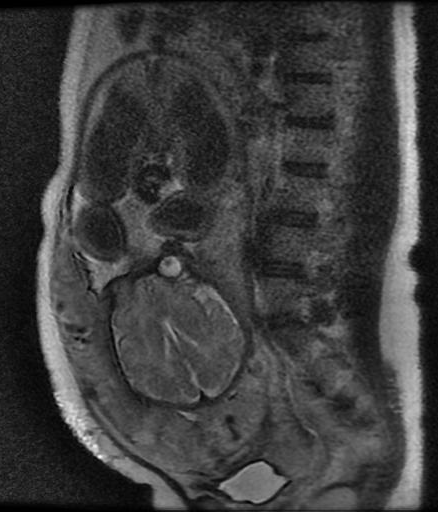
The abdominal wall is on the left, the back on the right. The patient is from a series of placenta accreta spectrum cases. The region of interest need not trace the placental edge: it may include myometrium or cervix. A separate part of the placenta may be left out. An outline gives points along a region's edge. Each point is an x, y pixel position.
Sagittal MRI of the gravid uterus, single-shot turbo spin echo (ssh-TSE).
Placental region of interest: outline 61,243 90,285 99,309 101,342 115,381 153,410 189,414 213,409 236,385 248,362 250,318 274,374 266,437 257,455 243,468 213,475 161,467 123,436 93,402 76,373 57,321 54,280.
The region fills about 7% of the picture. From top to bottom the region covers roughly 45% of the picture.